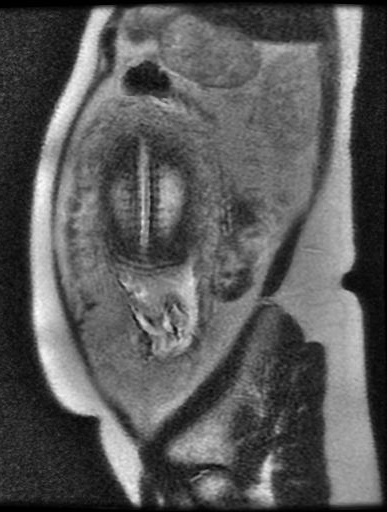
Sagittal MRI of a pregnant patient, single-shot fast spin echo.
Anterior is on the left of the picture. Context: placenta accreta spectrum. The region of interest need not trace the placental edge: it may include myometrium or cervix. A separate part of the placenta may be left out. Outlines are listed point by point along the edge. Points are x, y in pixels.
At its thickest the placenta accreta region of interest measures about 30% of its long extent. From top to bottom the region covers roughly 35% of the picture.
Position of the placenta accreta region of interest: outline 74,231 100,243 106,268 120,286 133,323 148,337 151,355 164,359 177,354 202,331 194,374 172,404 144,406 102,382 76,325 67,292.